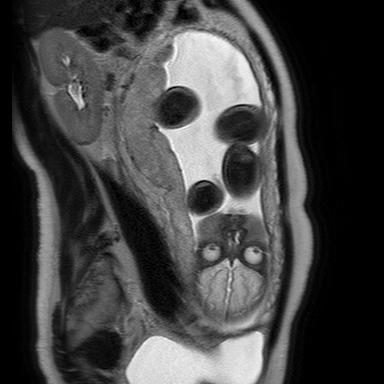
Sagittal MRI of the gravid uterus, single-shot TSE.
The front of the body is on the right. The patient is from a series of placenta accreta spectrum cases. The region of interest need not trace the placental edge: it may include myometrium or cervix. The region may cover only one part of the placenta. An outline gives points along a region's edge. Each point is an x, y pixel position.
- The region of interest for placenta accreta is at most about 15% as thick as it is long.
- It spans about 75% of the picture's height.
Region of interest for placenta accreta: outline (169, 38) (145, 47) (126, 73) (115, 101) (118, 143) (135, 189) (170, 246) (187, 313) (195, 317) (192, 228) (176, 160) (155, 123) (155, 103) (165, 88) (163, 68) (173, 49).